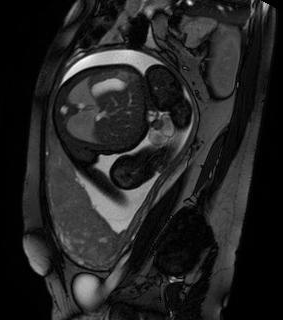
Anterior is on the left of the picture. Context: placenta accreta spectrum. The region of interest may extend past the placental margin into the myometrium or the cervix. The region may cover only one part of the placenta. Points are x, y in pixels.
Sagittal MRI of a pregnant patient, balanced turbo field echo.
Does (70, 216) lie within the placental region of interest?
Yes, it lies within the region.
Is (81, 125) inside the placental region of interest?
No.